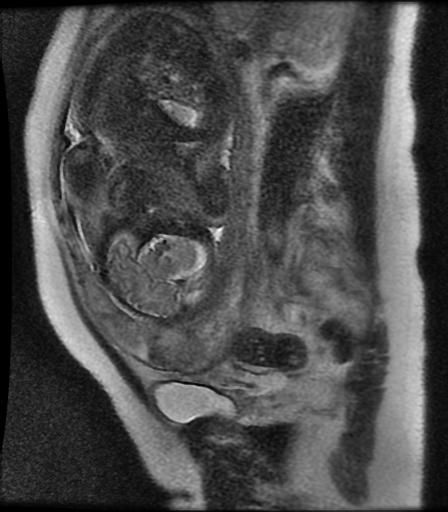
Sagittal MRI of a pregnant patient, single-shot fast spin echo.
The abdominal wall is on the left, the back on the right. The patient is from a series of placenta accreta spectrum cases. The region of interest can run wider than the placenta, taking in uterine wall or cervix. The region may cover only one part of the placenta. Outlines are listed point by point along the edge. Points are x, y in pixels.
Position of the placental region of interest: outline 236,220 243,220 241,331 232,349 209,370 178,373 159,368 128,353 98,330 66,234 114,303 153,323 175,323 198,314 213,294 221,240.
The region spans about 30% of the picture's height.